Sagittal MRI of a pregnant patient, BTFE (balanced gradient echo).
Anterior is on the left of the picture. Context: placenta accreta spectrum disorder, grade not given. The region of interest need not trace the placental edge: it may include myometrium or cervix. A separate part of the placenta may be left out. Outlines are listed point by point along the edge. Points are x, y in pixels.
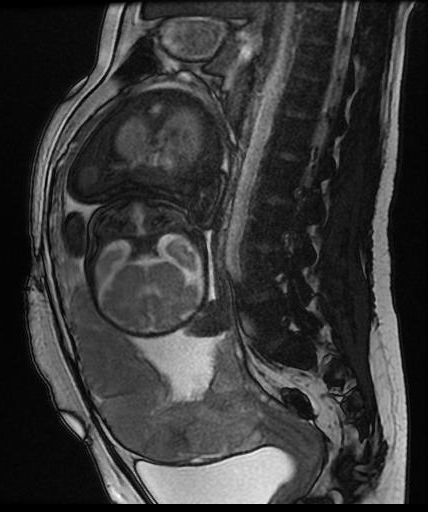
Position of the placenta accreta region of interest: outline 81,284 92,307 163,376 177,402 203,402 218,343 238,331 250,376 319,433 318,450 302,458 259,446 190,465 126,449 97,410 78,367 67,316 70,296.
Measurements: The region spans about 35% of the picture's height. It takes up about 9% of the picture's area.